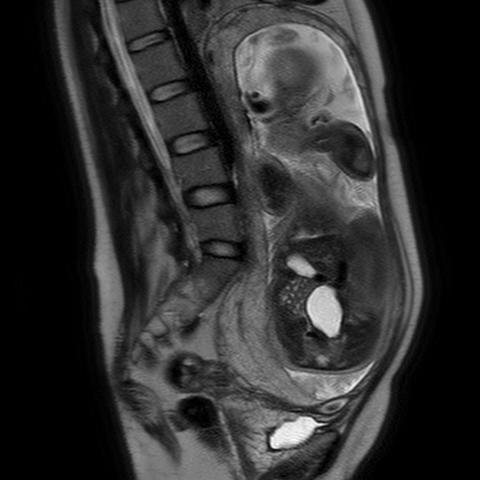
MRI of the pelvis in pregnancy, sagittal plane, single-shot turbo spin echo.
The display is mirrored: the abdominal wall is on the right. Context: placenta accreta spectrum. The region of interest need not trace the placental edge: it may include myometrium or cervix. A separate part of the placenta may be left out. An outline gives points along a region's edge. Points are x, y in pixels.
Position of the placenta accreta region of interest: outline (285, 1) (256, 1) (240, 6) (220, 17) (207, 36) (208, 69) (221, 99) (232, 145) (249, 256) (246, 267) (224, 299) (215, 330) (234, 378) (251, 396) (278, 407) (307, 410) (316, 403) (286, 376) (269, 354) (263, 332) (262, 224) (244, 160) (249, 136) (239, 104) (234, 51) (239, 40) (253, 28) (279, 22) (317, 27) (349, 46) (334, 19) (307, 6).
- At its thickest the region measures about 10% of its long extent.